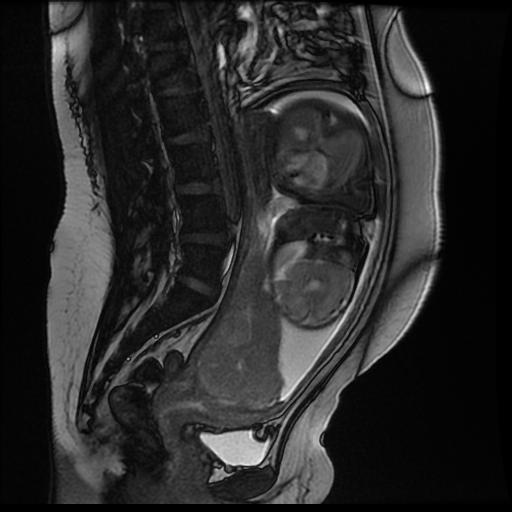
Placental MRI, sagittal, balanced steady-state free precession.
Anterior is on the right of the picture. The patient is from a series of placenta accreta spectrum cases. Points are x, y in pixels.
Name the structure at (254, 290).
Placenta.
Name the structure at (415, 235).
Subcutaneous fat.
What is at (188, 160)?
Maternal vertebral body.